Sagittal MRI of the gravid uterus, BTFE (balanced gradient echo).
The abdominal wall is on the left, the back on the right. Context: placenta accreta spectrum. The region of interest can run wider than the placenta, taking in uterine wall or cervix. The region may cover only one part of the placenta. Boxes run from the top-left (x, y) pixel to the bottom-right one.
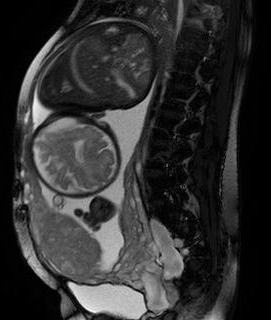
Region of interest for placenta accreta: box (34, 213) to (98, 283).
- The region spans about 20% of the picture's height.